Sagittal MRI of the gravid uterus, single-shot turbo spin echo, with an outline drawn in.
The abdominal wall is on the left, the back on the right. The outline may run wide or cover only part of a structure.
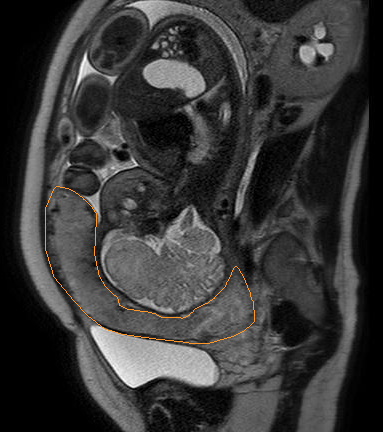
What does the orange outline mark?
The placental region of interest. It spans about 35% of the picture's height. It fills about 6% of the picture.